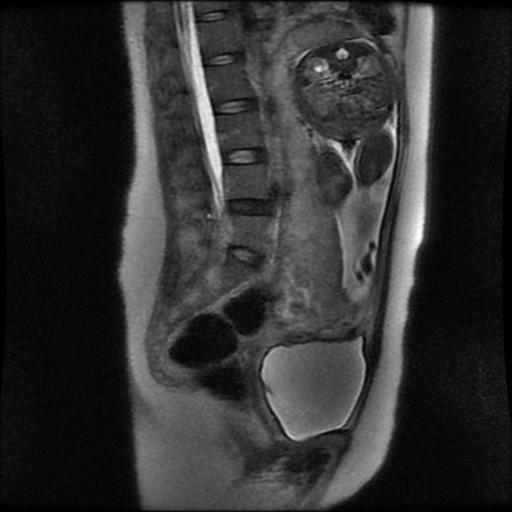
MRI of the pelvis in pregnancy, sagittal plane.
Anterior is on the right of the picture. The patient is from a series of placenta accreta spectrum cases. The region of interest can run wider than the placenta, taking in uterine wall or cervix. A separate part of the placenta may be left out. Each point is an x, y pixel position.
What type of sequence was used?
Single-shot turbo spin echo.
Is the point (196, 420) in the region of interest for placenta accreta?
No, it lies outside the region.
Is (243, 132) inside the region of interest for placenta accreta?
No, it is outside.
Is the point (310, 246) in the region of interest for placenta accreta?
Yes, it lies within the region.